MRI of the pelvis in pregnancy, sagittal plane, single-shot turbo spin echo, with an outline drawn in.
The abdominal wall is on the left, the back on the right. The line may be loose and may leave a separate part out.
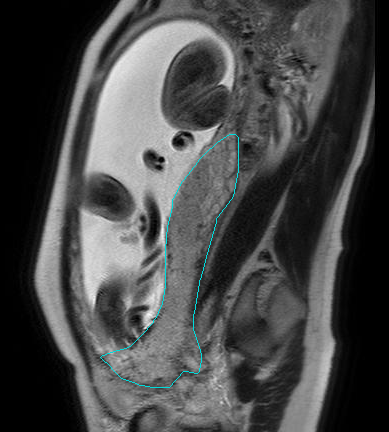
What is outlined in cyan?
The placental region of interest. It takes up about 7% of the picture's area. It is at most about 20% as thick as it is long.